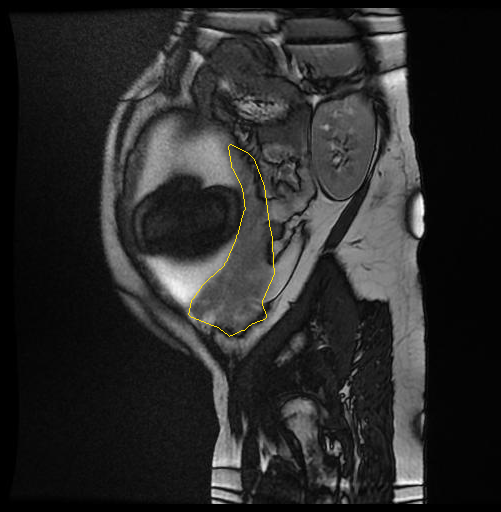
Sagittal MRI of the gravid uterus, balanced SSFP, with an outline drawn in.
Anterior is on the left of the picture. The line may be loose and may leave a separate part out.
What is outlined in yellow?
The placental region of interest. It is at most about 30% as thick as it is long. It spans about 35% of the picture's height.